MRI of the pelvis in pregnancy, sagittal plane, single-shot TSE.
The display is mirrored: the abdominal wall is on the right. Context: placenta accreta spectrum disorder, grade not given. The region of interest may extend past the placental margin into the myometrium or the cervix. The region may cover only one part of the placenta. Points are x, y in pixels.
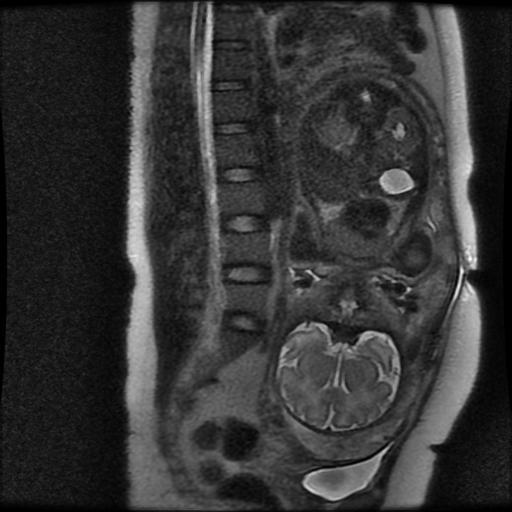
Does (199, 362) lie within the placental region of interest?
No.
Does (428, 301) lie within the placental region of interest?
Yes.